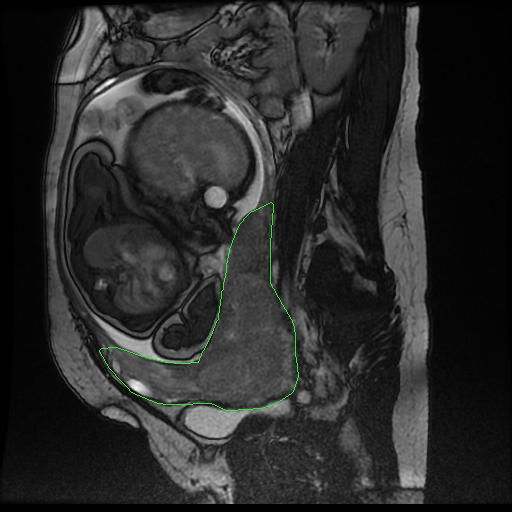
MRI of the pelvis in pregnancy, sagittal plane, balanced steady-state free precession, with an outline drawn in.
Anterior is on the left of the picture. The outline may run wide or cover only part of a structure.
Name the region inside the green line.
The region of interest for placenta accreta. It takes up about 6% of the picture's area.